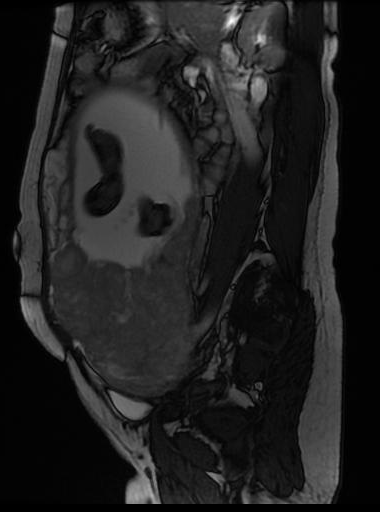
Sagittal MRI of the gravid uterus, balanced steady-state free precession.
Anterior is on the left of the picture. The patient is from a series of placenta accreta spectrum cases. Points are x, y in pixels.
Position of the maternal bowel: (206, 45).
Position of the paraspinal muscle: (301, 68) and (295, 169).
Position of the amniotic fluid: (158, 151) and (115, 235).
Position of the placenta: (97, 283) and (170, 294).
Position of the hip bone: (259, 321).
Position of the gluteal muscle: (284, 371) and (270, 424).